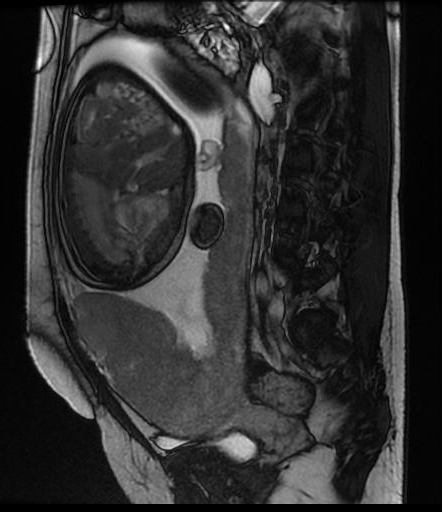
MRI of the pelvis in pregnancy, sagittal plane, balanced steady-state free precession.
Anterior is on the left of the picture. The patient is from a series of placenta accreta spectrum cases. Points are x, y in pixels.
Amniotic fluid: (140, 55).
Paraspinal muscle: (368, 64) and (366, 165).
Fetal brain: (111, 129) and (98, 206).
Placenta: (234, 224) and (149, 403).